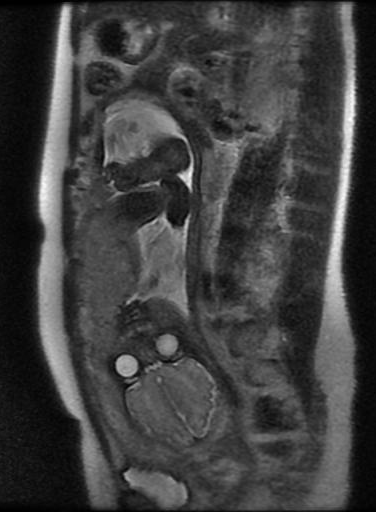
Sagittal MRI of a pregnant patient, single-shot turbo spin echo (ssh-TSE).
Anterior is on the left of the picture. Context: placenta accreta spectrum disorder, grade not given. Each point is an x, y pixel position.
Amniotic fluid: (159, 121).
Fetal limb: (127, 179) and (177, 201).
Iliopsoas muscle: (255, 185).
Paraspinal muscle: (306, 254) and (297, 313).
Myometrium: (181, 466).
Subcutaneous fat: (327, 483).